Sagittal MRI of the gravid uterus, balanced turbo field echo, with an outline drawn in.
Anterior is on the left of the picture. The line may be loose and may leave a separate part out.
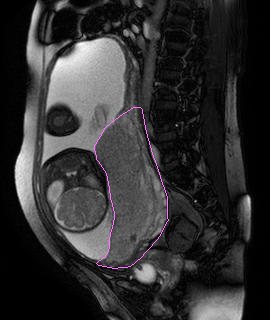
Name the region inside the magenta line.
The placenta accreta region of interest. It spans about 50% of the picture's height.